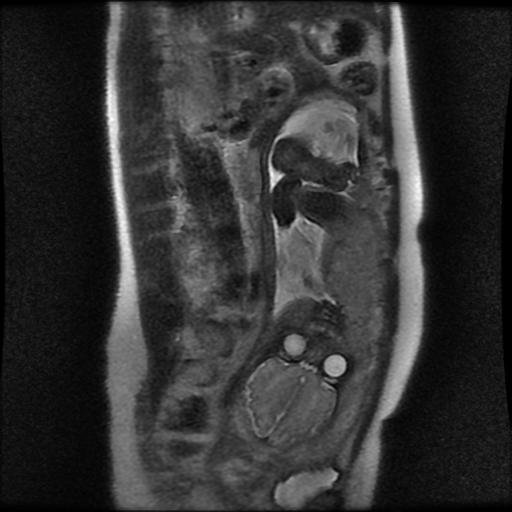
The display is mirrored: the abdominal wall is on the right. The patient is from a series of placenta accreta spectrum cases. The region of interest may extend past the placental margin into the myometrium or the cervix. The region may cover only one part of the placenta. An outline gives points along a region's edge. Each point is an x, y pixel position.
MRI of the pelvis in pregnancy, sagittal plane, single-shot fast spin echo.
The region of interest for placenta accreta spans about 60% of the picture's height.
Region of interest for placenta accreta: outline 369,178 363,207 335,245 330,263 330,274 348,303 356,353 332,426 314,445 289,453 241,449 225,434 210,462 210,475 220,486 235,491 262,481 323,471 348,439 382,350 391,286 389,230 383,204.